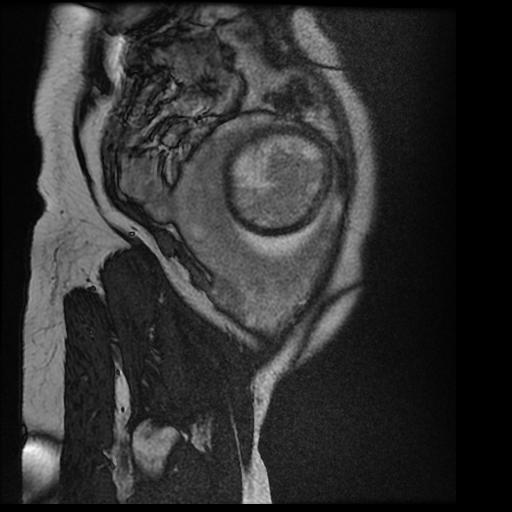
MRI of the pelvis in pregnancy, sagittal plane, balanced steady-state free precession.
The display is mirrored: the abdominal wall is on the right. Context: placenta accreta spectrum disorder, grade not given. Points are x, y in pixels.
Position of the subcutaneous fat: (69, 52).
Position of the maternal bowel: (318, 85).
Position of the placenta: (225, 257) and (267, 312).
Position of the gluteal muscle: (83, 307).